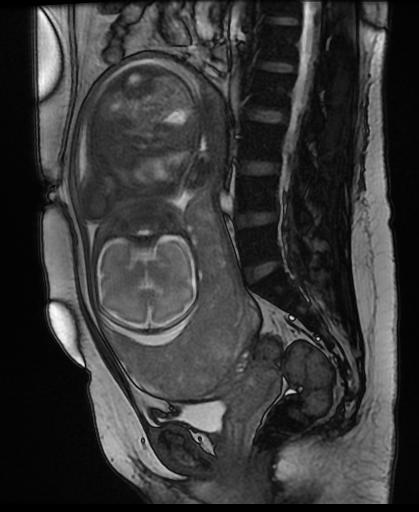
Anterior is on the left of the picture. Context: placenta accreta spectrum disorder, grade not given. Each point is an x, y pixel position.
Sagittal MRI of the gravid uterus, balanced steady-state free precession.
Fetal trunk: (146, 120).
Maternal vertebral body: (259, 243).
Cervix: (268, 383).
Subcutaneous fat: (362, 464).